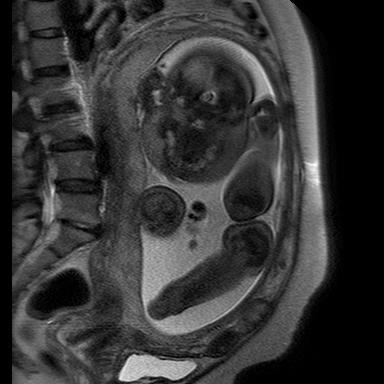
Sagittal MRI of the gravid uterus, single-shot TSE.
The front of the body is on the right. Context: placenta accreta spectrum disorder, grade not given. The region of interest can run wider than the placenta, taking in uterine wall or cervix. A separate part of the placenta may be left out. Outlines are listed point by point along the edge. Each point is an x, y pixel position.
Position of the placenta accreta region of interest: outline 186,14 145,26 99,64 99,113 109,142 111,178 106,223 88,267 96,301 90,312 56,318 48,328 53,350 82,369 100,373 126,346 136,348 155,335 142,318 139,298 139,241 131,214 143,187 144,164 131,107 135,81 145,67 163,51 204,30.
From top to bottom the region covers roughly 95% of the picture.